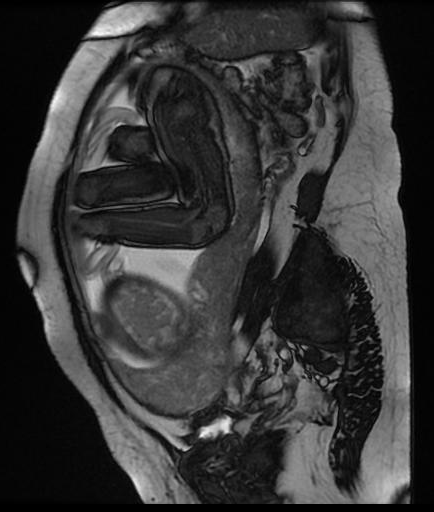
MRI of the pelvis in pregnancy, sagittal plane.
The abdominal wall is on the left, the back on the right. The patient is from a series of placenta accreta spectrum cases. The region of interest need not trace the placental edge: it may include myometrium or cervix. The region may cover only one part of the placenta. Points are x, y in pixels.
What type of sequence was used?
BTFE (balanced gradient echo).
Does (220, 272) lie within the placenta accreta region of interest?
Yes, it is inside.
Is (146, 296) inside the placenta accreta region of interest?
No, it is outside.